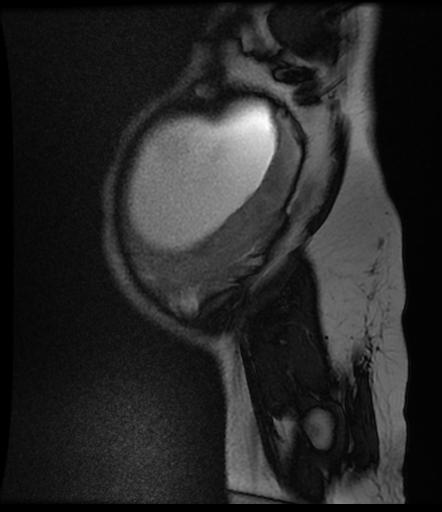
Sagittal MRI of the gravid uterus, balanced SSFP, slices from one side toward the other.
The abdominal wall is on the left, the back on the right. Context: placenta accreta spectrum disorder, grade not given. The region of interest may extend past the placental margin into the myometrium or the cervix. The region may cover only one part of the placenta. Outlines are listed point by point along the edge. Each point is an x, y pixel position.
Image 1: placenta accreta region of interest, outline 285,105 302,151 285,198 282,232 254,270 194,314 160,307 129,269 121,242 125,219 155,254 180,253 211,237 266,177 281,134 278,109.
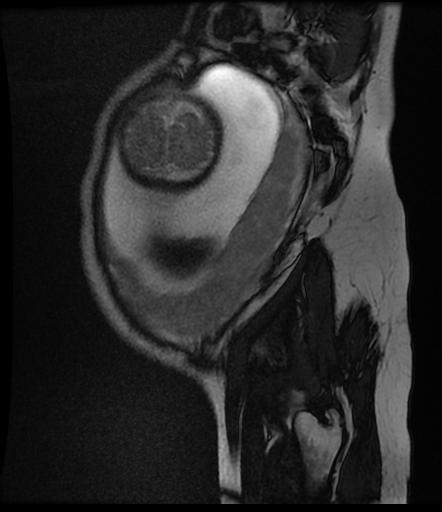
Image 2: region of interest, outline 288,91 312,152 301,194 259,290 216,341 203,336 198,349 191,352 166,343 141,328 111,294 97,212 111,256 127,262 139,285 174,299 192,292 219,265 265,178 283,136 287,116 284,93.
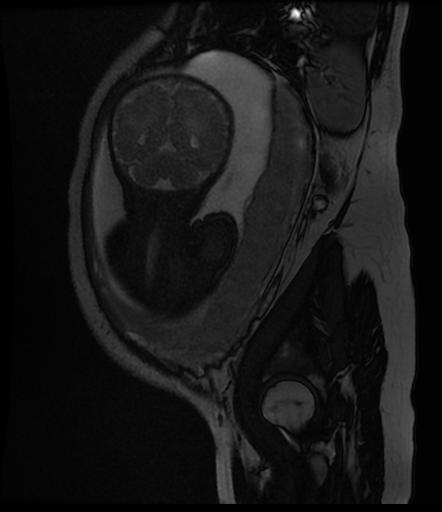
Image 3: region of interest, outline 277,74 304,103 312,129 302,203 247,332 219,366 207,364 199,375 169,370 118,333 94,280 130,312 162,326 201,312 245,240 247,213 273,149.
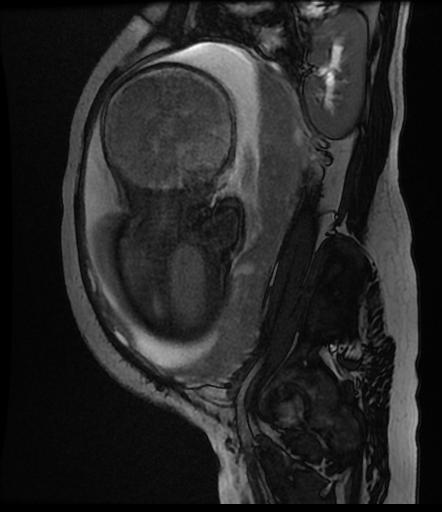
Image 4: region of interest, outline 259,62 286,78 301,105 306,131 301,199 278,245 250,352 223,387 189,387 160,371 198,364 215,342 235,264 256,240 263,158.
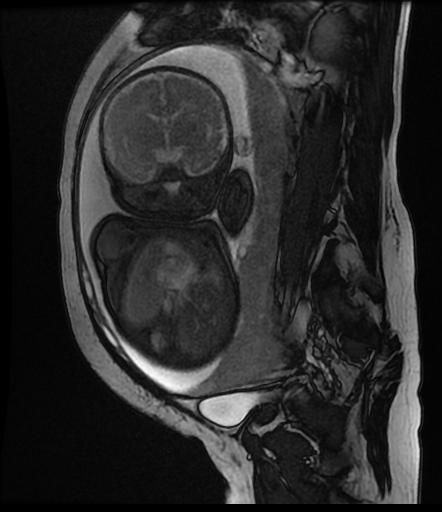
Image 5: region of interest, outline 244,52 269,63 293,127 293,174 274,289 278,321 291,339 291,365 273,382 190,396 215,374 235,337 243,309 239,270 255,236 258,151.
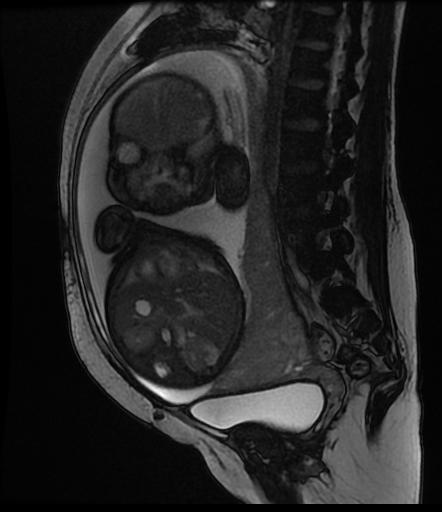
Image 6: region of interest, outline 264,107 266,189 278,259 303,319 311,364 289,382 218,397 210,393 234,360 253,307 244,259 254,187 250,126 254,110.
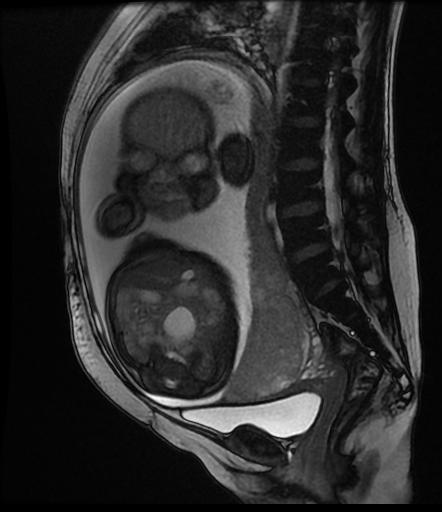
Image 7: region of interest, outline 255,91 272,114 275,148 265,215 287,273 313,320 325,354 323,363 343,370 345,385 338,403 311,391 225,402 257,311 246,215 257,171 252,133.
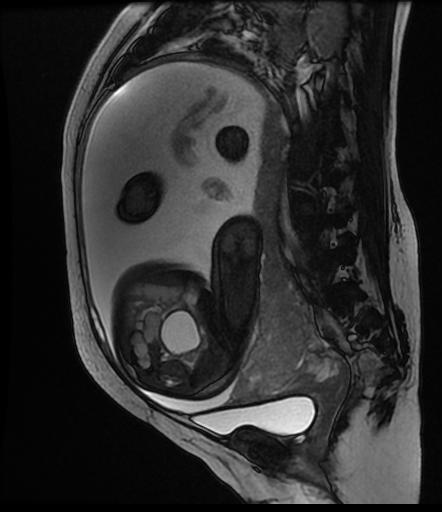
Image 8: region of interest, outline 269,90 284,114 288,137 278,191 278,233 285,261 296,270 319,333 346,360 349,383 337,404 307,395 228,404 261,328 264,229 254,210.
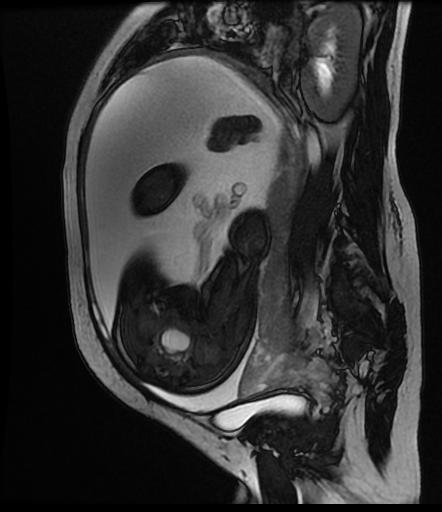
Image 9: region of interest, outline 293,117 307,164 291,223 286,259 293,327 297,347 304,354 316,356 324,362 328,390 314,393 299,388 277,388 242,400 240,387 247,362 260,336 262,297 276,247 276,229 268,214 268,198.
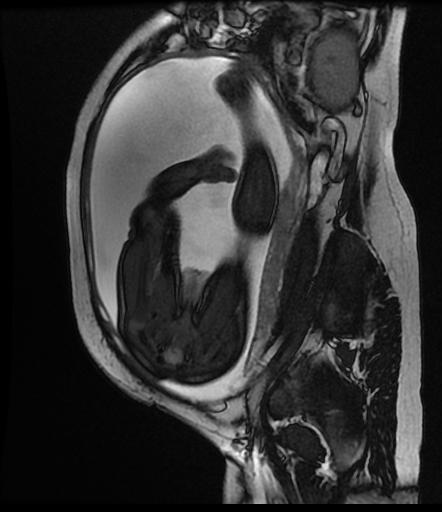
Image 10: region of interest, outline 284,117 303,139 307,162 305,200 294,234 287,268 280,282 272,331 254,365 245,370 258,329 258,303 266,260 274,236 278,211 292,169 293,150 287,137.